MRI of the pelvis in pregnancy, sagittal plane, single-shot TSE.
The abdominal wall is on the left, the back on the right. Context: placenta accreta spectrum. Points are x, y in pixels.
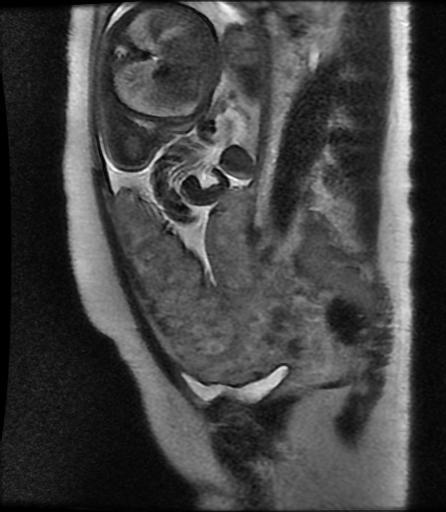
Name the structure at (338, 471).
Subcutaneous fat.
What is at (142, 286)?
Placenta.
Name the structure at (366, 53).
Paraspinal muscle.
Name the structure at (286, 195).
Iliopsoas muscle.
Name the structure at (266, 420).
Pubic bone.